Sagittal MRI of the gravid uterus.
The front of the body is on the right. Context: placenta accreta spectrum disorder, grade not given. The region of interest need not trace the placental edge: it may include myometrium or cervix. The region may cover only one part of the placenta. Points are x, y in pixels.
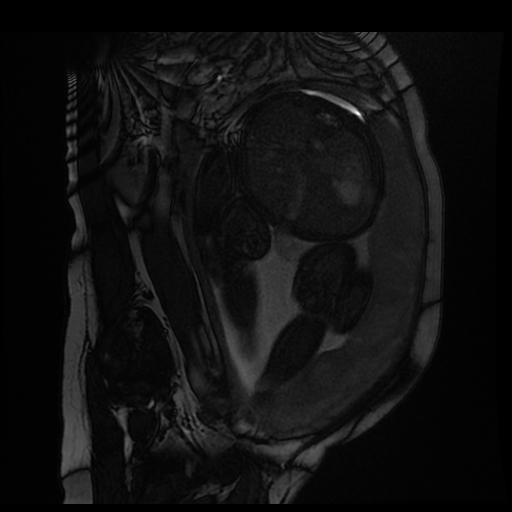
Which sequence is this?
BTFE (balanced gradient echo).
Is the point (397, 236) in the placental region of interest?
Yes, it is inside.
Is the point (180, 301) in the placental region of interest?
No, it is outside.